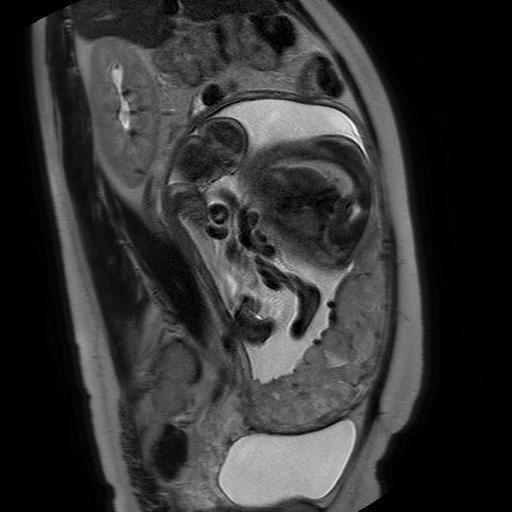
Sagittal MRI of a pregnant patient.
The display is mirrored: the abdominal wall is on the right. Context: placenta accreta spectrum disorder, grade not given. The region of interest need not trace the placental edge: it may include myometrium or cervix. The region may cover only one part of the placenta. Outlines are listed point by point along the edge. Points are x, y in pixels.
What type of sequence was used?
Single-shot TSE.
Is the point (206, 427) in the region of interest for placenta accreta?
No, it lies outside the region.
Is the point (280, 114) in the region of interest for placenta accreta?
No, it lies outside the region.
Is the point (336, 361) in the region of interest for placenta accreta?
Yes.
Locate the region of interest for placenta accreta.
Region of interest for placenta accreta: outline 374,221 334,297 322,338 296,373 266,383 244,378 250,423 268,432 316,428 351,410 375,380 385,346 390,249 386,230.